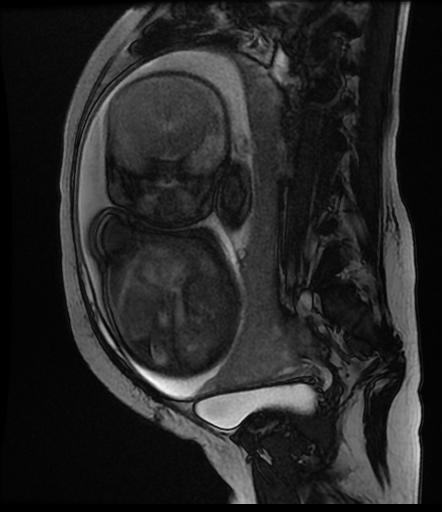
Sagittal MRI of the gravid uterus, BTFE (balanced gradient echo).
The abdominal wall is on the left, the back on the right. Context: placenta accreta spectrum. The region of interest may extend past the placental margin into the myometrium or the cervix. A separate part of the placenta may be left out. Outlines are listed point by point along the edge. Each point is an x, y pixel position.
- The region of interest for placenta accreta is at most about 15% as thick as it is long.
- It spans about 65% of the picture's height.
Position of the region of interest for placenta accreta: outline (238, 53) (265, 71) (284, 96) (278, 285) (299, 374) (285, 382) (196, 398) (231, 358) (248, 313) (250, 290) (241, 255) (249, 245) (255, 222) (254, 143).